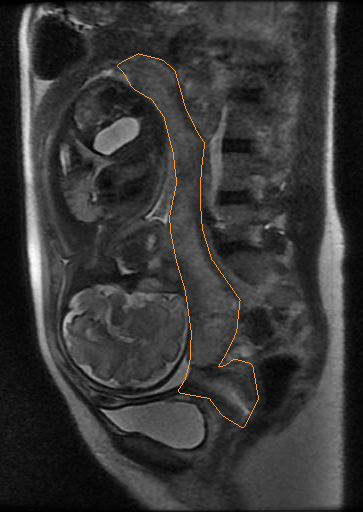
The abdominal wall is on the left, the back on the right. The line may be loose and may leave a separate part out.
Sagittal MRI of a pregnant patient, single-shot TSE, with an outline drawn in.
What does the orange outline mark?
The placenta accreta region of interest. At its thickest the region measures about 15% of its long extent.